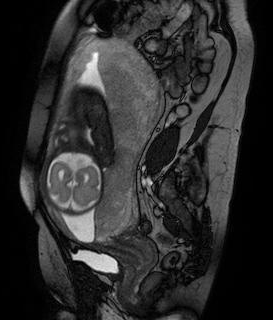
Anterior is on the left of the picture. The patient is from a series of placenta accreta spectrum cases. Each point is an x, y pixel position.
MRI of the pelvis in pregnancy, sagittal plane, balanced turbo field echo.
Position of the amniotic fluid: (88, 76) and (79, 225).
Position of the placenta: (116, 86) and (128, 121).
Position of the fetal trunk: (95, 108).
Position of the iliopsoas muscle: (162, 150).
Position of the pubic bone: (88, 291).